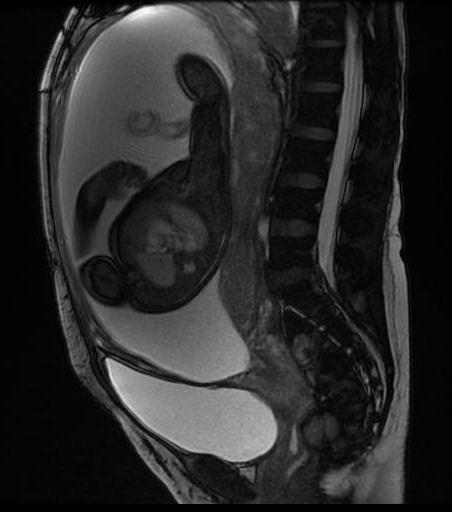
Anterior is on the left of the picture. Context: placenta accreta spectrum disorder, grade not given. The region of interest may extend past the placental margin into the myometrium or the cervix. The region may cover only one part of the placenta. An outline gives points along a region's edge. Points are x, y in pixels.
Sagittal MRI of a pregnant patient, balanced turbo field echo.
- The region of interest for placenta accreta spans about 80% of the picture's height.
Position of the region of interest for placenta accreta: outline 223,8 241,10 261,30 282,110 279,145 268,173 257,238 286,340 312,385 312,404 302,413 285,412 257,392 232,384 247,373 253,356 220,295 220,270 235,224 231,109 236,61 213,15.